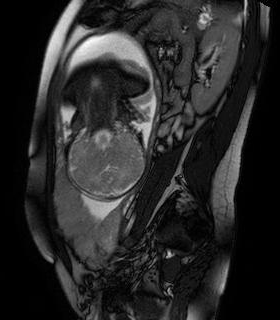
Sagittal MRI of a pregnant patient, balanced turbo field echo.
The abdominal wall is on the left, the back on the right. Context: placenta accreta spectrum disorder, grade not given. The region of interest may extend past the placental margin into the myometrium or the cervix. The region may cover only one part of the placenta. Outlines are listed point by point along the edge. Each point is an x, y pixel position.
Measurements: At its thickest the region of interest for placenta accreta measures about 35% of its long extent. It spans about 35% of the picture's height.
Position of the region of interest for placenta accreta: outline 63,161 70,185 93,219 98,222 106,218 121,204 116,239 109,256 98,266 86,264 74,251 54,214 56,174.